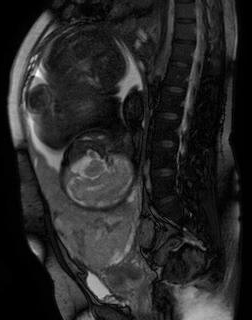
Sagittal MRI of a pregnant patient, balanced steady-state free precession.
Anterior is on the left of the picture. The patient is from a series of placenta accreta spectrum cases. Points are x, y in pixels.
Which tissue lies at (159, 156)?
Maternal vertebral body.
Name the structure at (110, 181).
Fetal brain.
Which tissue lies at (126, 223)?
Placenta.
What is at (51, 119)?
Fetal limb.
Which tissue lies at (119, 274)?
Cervix.